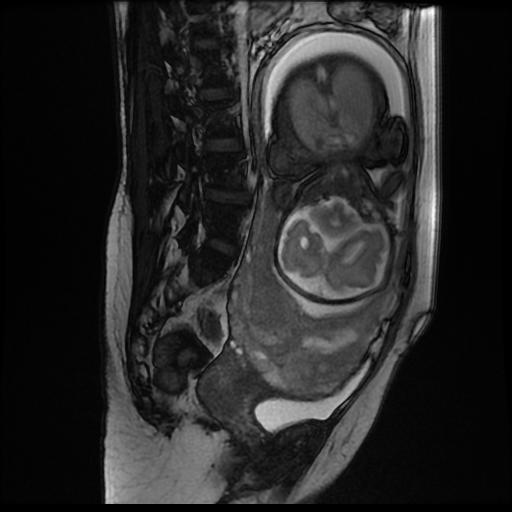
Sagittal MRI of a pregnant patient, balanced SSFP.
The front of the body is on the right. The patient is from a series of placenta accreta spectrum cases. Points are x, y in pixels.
Position of the fetal trunk: (341, 119).
Position of the maternal vertebral body: (221, 218).
Position of the fetal brain: (376, 241) and (339, 274).
Position of the maternal bladder: (273, 418).
Position of the subcutaneous fat: (159, 463).